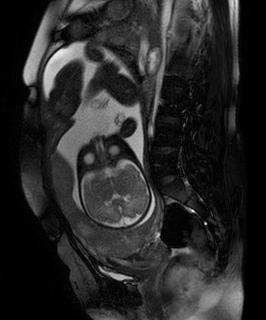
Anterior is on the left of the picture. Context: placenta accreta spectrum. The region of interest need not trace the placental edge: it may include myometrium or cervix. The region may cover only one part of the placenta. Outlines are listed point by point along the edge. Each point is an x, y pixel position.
Sagittal MRI of a pregnant patient, balanced steady-state free precession.
Placenta accreta region of interest: outline 55,152 73,175 71,198 80,212 99,227 130,230 140,226 154,213 159,192 163,198 159,237 168,249 159,271 146,276 107,266 90,254 63,217 48,183 48,159.
- From top to bottom the region covers roughly 40% of the picture.